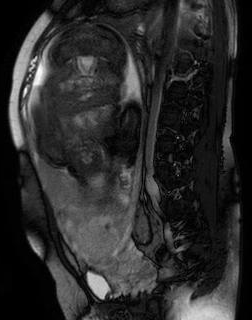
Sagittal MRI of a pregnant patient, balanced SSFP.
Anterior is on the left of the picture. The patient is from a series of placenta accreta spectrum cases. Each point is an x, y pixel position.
Amniotic fluid: (41, 68).
Fetal limb: (48, 127).
Placenta: (102, 237).